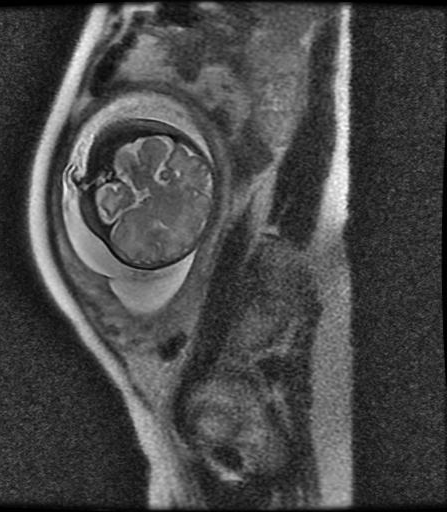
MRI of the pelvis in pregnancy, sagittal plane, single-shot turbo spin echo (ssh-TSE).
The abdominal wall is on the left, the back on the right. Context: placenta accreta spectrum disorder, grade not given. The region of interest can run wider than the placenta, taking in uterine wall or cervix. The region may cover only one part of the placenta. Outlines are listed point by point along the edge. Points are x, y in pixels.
{"placenta accreta region of interest": "outline (203, 244) (203, 279) (192, 331) (187, 333) (188, 328) (182, 325) (150, 350) (116, 350) (77, 300) (73, 266) (105, 276) (129, 313) (148, 318) (170, 306)"}
The region takes up about 2% of the picture's area.